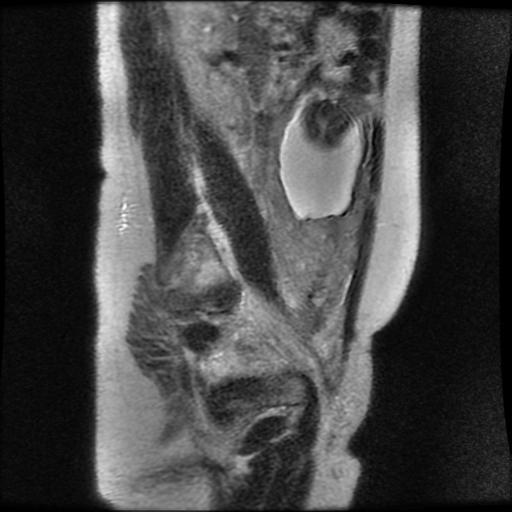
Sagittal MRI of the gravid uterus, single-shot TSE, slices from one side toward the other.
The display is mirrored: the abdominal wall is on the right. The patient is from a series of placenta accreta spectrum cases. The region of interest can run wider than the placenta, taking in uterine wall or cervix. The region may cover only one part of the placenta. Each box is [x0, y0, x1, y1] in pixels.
Image 1: placental region of interest, box [273, 212, 363, 325].
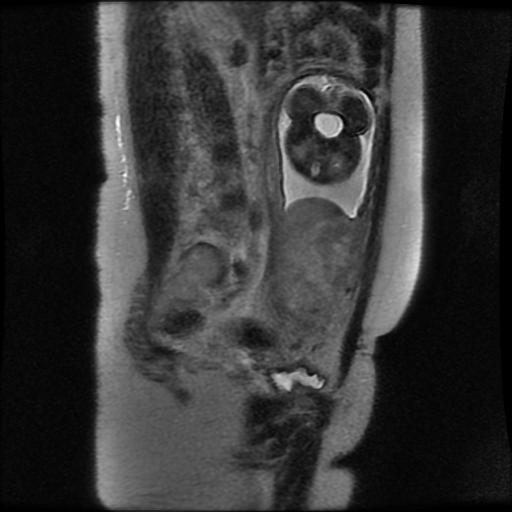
Image 2: region of interest, box [256, 199, 369, 349].
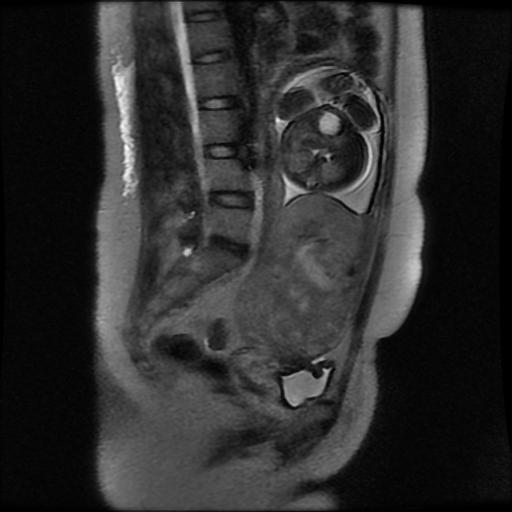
Image 3: region of interest, box [236, 183, 376, 358].
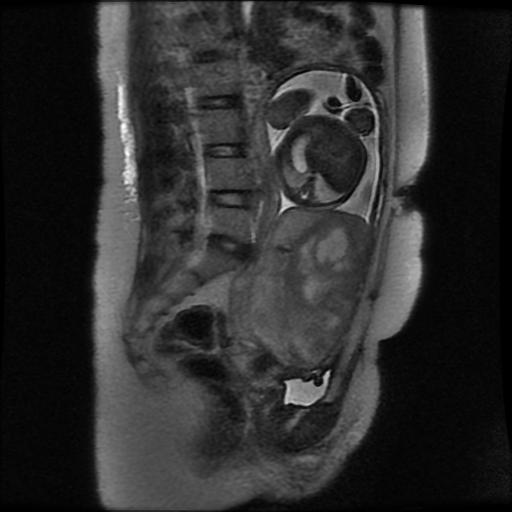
Image 4: region of interest, box [223, 204, 377, 387].
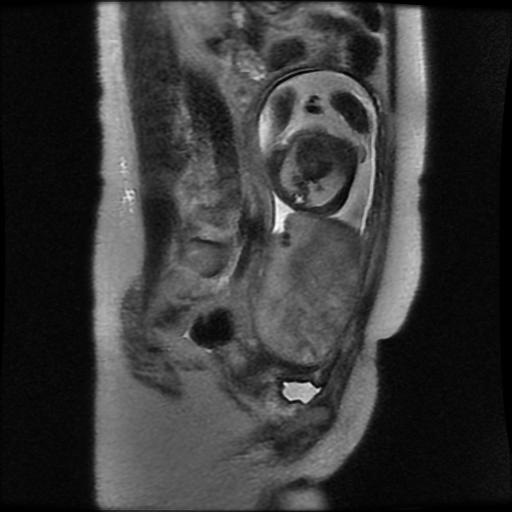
Image 5: region of interest, box [249, 215, 369, 370].
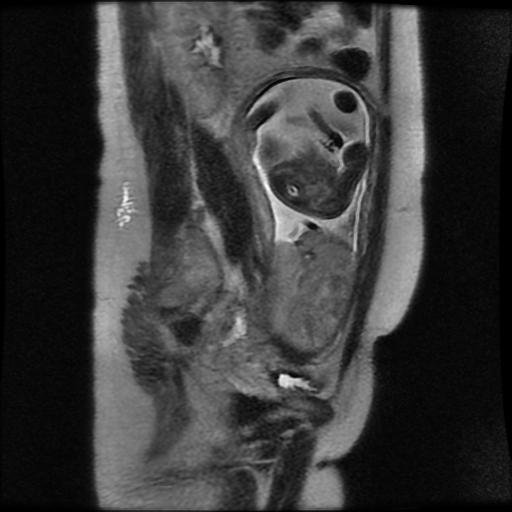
Image 6: region of interest, box [260, 231, 356, 356].